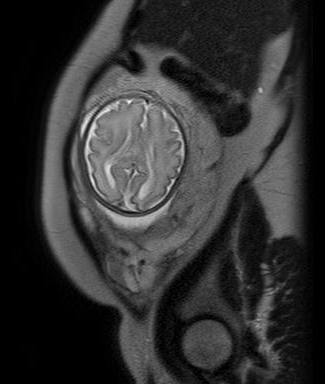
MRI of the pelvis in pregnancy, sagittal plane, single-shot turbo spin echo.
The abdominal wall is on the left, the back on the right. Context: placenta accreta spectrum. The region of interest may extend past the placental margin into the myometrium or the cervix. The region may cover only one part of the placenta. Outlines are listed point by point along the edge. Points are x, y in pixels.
The placenta accreta region of interest spans about 50% of the picture's height. It fills about 6% of the picture.
{"placenta accreta region of interest": "outline 173,100 214,129 219,161 213,201 199,229 162,260 162,274 144,291 137,291 107,273 109,227 121,235 142,232 172,208 191,154 188,125"}